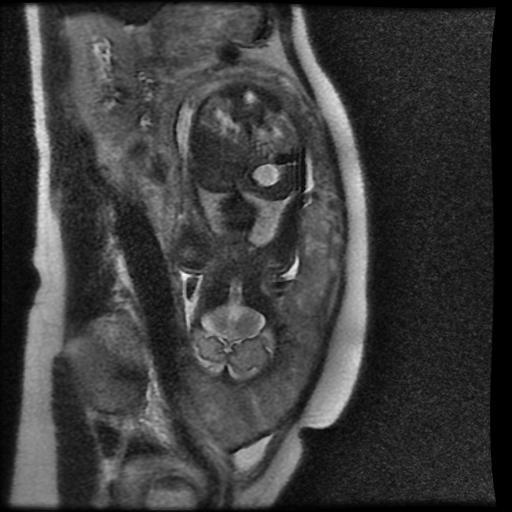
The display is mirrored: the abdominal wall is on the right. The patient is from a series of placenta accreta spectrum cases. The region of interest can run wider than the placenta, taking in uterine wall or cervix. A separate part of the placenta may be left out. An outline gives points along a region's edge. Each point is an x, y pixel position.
Placental MRI, sagittal.
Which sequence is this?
Single-shot fast spin echo.
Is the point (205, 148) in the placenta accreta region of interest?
No, it is outside.
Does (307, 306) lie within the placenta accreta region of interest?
Yes, it is inside.
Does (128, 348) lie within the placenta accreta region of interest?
No.
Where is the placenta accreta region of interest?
Placenta accreta region of interest: outline (322, 194) (306, 208) (298, 278) (284, 298) (285, 342) (277, 368) (265, 380) (236, 387) (181, 365) (187, 400) (219, 447) (236, 447) (284, 417) (317, 358) (336, 271) (333, 209).